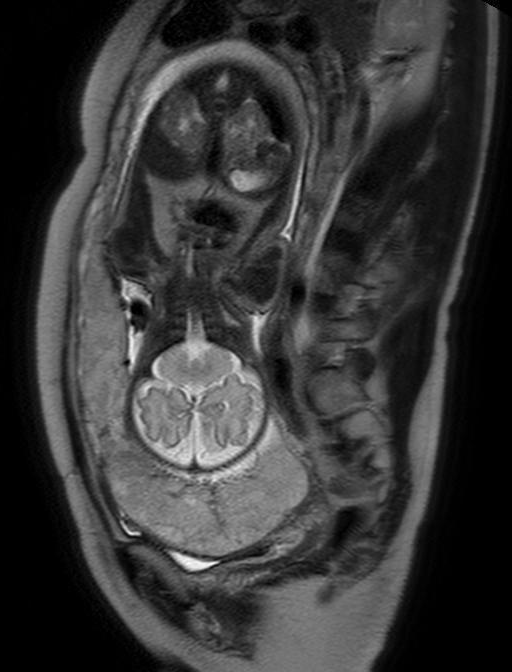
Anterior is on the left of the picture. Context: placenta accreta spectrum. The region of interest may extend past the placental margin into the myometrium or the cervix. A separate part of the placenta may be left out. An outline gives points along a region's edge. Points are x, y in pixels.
Sagittal MRI of a pregnant patient, single-shot turbo spin echo.
- The placenta accreta region of interest fills about 8% of the picture.
- From top to bottom the region covers roughly 55% of the picture.
Position of the placenta accreta region of interest: outline (106, 193) (108, 255) (126, 316) (124, 427) (139, 457) (162, 475) (218, 488) (262, 458) (283, 421) (321, 477) (320, 505) (296, 533) (193, 558) (137, 528) (107, 482) (81, 413) (75, 365) (75, 277).